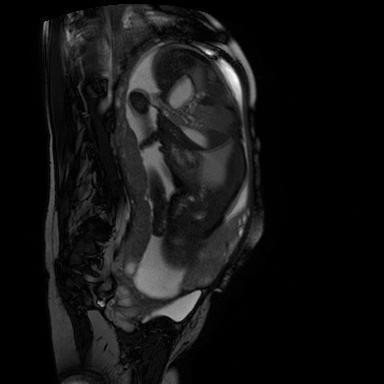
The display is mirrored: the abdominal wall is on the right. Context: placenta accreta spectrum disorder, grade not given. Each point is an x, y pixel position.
Placental MRI, sagittal, BTFE (balanced gradient echo).
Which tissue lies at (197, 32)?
Maternal bowel.
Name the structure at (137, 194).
Placenta.
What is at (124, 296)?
Cervix.
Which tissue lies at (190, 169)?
Fetal trunk.
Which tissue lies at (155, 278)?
Amniotic fluid.